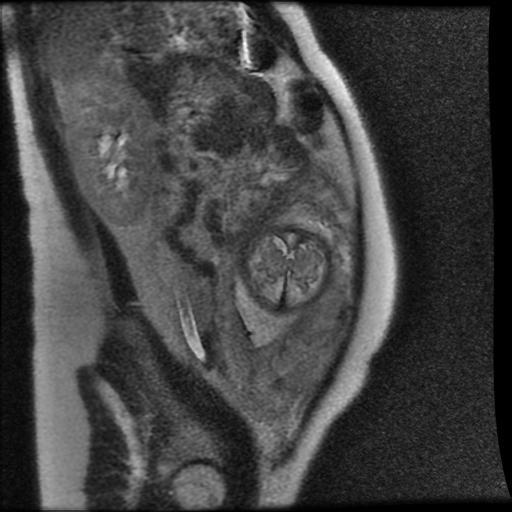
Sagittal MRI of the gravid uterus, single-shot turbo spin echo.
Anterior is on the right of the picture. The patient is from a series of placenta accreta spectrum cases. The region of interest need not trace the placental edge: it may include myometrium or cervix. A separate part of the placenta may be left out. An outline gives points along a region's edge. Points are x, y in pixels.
Position of the region of interest for placenta accreta: outline 347,274 335,278 316,303 261,347 243,324 229,287 215,278 221,373 254,420 281,417 328,367 347,331 352,303 352,280.
Measurements: From top to bottom the region covers roughly 30% of the picture.